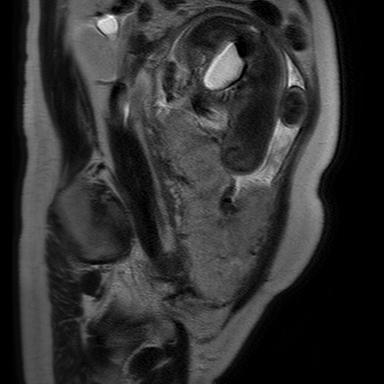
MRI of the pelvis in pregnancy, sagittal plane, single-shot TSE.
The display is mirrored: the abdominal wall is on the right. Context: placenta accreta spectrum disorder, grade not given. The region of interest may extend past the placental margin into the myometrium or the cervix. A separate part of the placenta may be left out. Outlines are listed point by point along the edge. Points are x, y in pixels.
At its thickest the region of interest for placenta accreta measures about 35% of its long extent. It fills about 10% of the picture.
Region of interest for placenta accreta: outline 171,106 142,122 174,222 185,271 183,288 193,300 226,304 239,295 263,257 275,197 270,183 252,186 242,193 238,210 222,217 223,191 231,178 218,144 192,114.